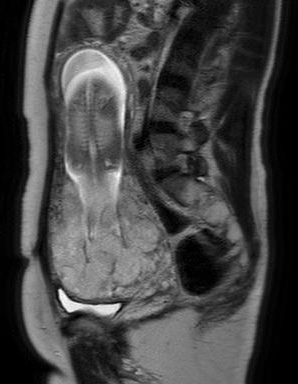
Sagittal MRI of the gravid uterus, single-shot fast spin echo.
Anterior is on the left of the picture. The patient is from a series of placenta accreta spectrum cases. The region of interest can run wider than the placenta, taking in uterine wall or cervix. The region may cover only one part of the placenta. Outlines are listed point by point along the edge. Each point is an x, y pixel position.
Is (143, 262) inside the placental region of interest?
Yes, it lies within the region.
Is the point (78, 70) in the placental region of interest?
No, it is outside.
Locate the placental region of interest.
Placental region of interest: outline 128,163 166,236 176,284 172,294 162,299 76,301 59,284 48,249 54,176 63,170 73,185 85,240 91,243 112,235 122,242 116,200.